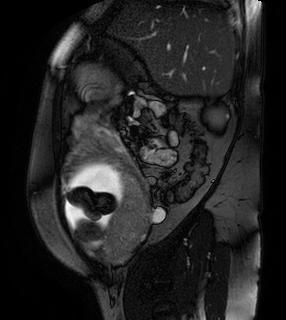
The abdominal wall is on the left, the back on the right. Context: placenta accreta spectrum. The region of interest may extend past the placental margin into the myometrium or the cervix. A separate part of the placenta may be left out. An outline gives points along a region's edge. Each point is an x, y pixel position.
Sagittal MRI of a pregnant patient, balanced steady-state free precession.
Position of the placenta accreta region of interest: outline (121, 162) (132, 164) (144, 180) (150, 225) (147, 238) (140, 247) (127, 259) (112, 263) (94, 258) (86, 248) (89, 244) (99, 243) (106, 225) (122, 201) (124, 193) (119, 175).
The region fills about 4% of the picture.